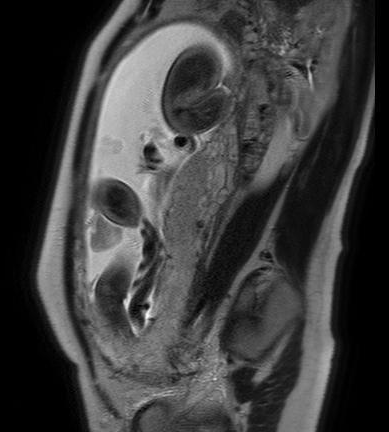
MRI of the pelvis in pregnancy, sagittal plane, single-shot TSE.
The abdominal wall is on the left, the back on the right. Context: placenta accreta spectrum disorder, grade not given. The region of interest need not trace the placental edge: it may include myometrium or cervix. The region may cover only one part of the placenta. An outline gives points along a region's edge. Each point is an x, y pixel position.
The placental region of interest spans about 55% of the picture's height. At its thickest the region measures about 20% of its long extent.
Position of the placental region of interest: outline 214,141 236,148 234,177 186,300 181,353 166,382 133,378 115,367 91,336 89,306 117,339 145,336 155,318 166,262 164,215 173,180 195,153.